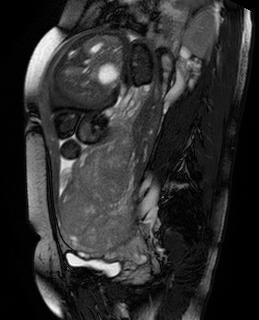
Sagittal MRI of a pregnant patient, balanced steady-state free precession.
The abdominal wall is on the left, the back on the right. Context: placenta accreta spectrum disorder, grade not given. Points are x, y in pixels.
Position of the maternal bowel: (167, 25).
Position of the paraspinal muscle: (218, 52).
Position of the fetal trunk: (107, 74).
Position of the iliopsoas muscle: (164, 174).
Position of the gluteal muscle: (187, 269).